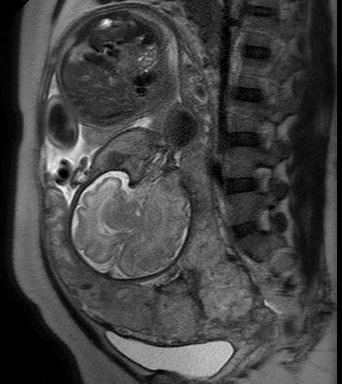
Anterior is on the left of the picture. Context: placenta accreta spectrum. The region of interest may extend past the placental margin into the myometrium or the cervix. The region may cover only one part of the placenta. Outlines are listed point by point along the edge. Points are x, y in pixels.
Sagittal MRI of a pregnant patient, single-shot turbo spin echo (ssh-TSE).
Position of the region of interest for placenta accreta: outline 210,131 207,163 212,191 229,243 273,315 270,330 253,344 235,349 227,340 172,346 120,334 72,302 44,235 45,190 52,187 62,195 65,244 84,270 105,281 149,289 168,285 179,270 192,226 192,200 182,161 201,134.
Measurements: From top to bottom the region covers roughly 55% of the picture. It takes up about 14% of the picture's area.